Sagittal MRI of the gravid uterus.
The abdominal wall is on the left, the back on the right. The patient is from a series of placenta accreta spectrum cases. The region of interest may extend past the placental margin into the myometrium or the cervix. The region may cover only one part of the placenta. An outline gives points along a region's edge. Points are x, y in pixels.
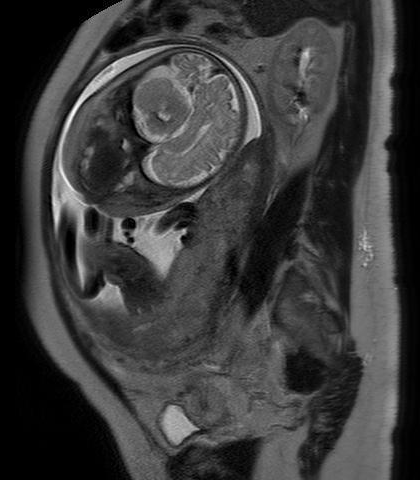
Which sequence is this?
Single-shot TSE.
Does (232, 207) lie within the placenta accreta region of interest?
Yes.
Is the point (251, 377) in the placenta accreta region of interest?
No, it is outside.
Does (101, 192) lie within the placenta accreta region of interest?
No, it is outside.
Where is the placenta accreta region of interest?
Placenta accreta region of interest: outline (253, 140) (272, 141) (271, 176) (217, 347) (184, 368) (148, 375) (119, 363) (99, 343) (91, 310) (139, 315) (162, 307) (173, 292) (172, 270) (202, 220) (199, 202).